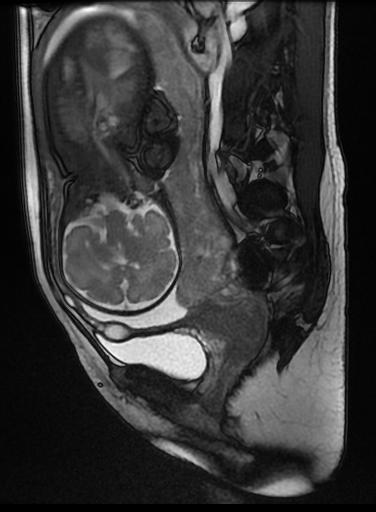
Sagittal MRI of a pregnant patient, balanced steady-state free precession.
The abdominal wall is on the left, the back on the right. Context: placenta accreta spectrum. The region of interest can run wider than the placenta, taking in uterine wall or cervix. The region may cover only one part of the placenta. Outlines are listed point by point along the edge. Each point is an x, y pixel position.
Position of the placenta accreta region of interest: outline (147, 7) (173, 23) (203, 77) (206, 173) (232, 252) (229, 280) (213, 296) (262, 305) (264, 341) (248, 366) (229, 354) (224, 337) (186, 324) (180, 303) (182, 232) (166, 183) (180, 154) (180, 128) (137, 16).
- The region takes up about 7% of the picture's area.
- It is at most about 15% as thick as it is long.